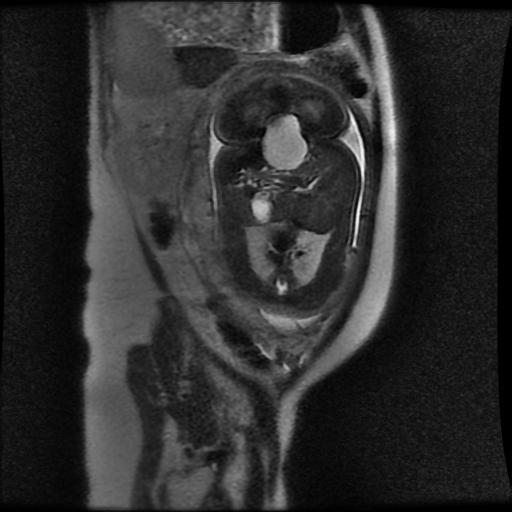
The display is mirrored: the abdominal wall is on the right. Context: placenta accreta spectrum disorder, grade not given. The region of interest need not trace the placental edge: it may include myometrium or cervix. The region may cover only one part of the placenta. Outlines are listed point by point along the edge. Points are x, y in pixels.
MRI of the pelvis in pregnancy, sagittal plane, single-shot turbo spin echo (ssh-TSE).
Placenta accreta region of interest: outline 203,103 180,178 180,219 188,254 201,283 240,321 255,345 272,360 294,361 314,349 329,321 324,318 291,333 272,328 222,279 212,249.
The region is at most about 10% as thick as it is long. It takes up about 3% of the picture's area.